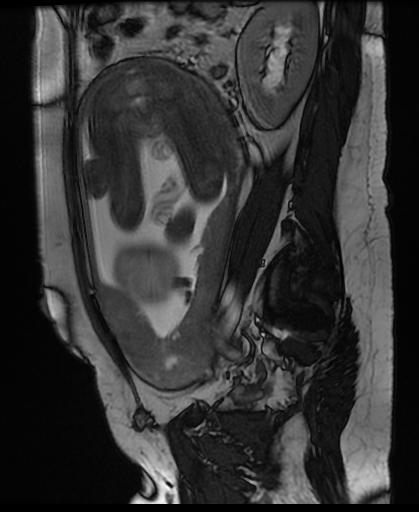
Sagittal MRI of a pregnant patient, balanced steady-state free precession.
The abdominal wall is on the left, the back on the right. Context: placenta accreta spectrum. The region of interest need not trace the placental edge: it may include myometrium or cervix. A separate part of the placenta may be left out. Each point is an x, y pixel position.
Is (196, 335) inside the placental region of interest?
Yes, it lies within the region.
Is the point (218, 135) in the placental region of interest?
No.
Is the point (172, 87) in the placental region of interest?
No, it lies outside the region.